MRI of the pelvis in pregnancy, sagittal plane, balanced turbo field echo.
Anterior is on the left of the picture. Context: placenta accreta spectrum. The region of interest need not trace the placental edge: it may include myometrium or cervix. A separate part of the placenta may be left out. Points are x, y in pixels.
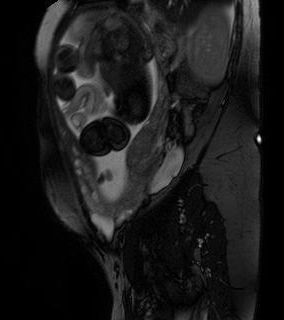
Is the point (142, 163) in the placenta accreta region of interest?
Yes, it is inside.
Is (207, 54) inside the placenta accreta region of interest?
No, it lies outside the region.